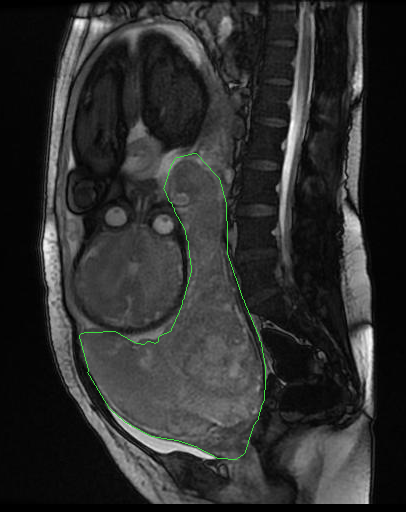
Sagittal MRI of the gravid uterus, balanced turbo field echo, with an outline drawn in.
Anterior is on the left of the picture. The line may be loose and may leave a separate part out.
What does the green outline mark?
The region of interest for placenta accreta. It is at most about 40% as thick as it is long. It spans about 60% of the picture's height.